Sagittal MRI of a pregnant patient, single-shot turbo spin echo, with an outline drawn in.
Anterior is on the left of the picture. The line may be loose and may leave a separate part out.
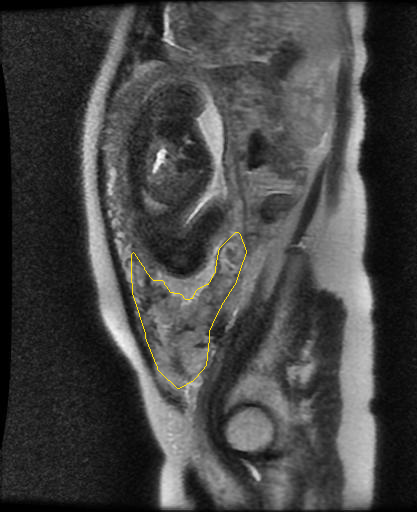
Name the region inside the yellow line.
The placental region of interest. From top to bottom the region covers roughly 30% of the picture. It takes up about 3% of the picture's area.